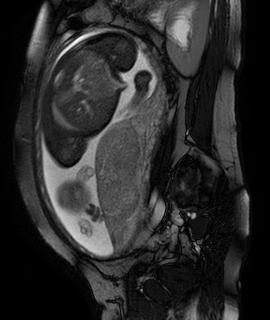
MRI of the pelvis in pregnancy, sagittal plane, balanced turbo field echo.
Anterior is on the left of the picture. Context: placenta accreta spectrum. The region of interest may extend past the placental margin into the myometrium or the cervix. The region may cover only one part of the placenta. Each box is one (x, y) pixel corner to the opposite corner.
Region of interest for placenta accreta: box (96, 120) to (163, 255).
At its thickest the region measures about 40% of its long extent.